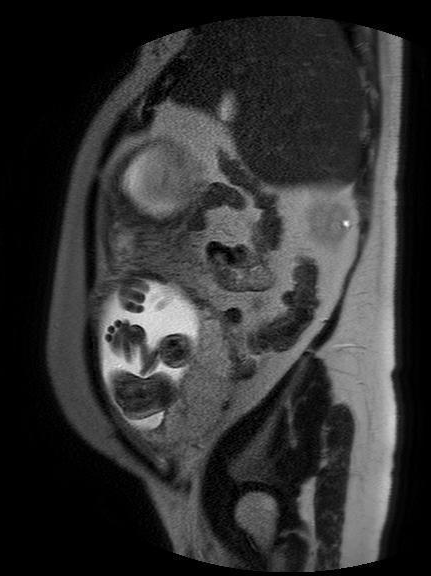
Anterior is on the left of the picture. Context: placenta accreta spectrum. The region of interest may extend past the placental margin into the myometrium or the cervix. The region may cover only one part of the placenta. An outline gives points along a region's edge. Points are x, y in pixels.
Sagittal MRI of a pregnant patient.
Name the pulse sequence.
Single-shot turbo spin echo (ssh-TSE).
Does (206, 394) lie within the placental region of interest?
Yes.
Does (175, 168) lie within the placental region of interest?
No, it lies outside the region.
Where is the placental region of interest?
Placental region of interest: outline 208,303 228,332 230,399 212,434 188,454 169,455 139,435 161,425 182,391 197,357 202,308.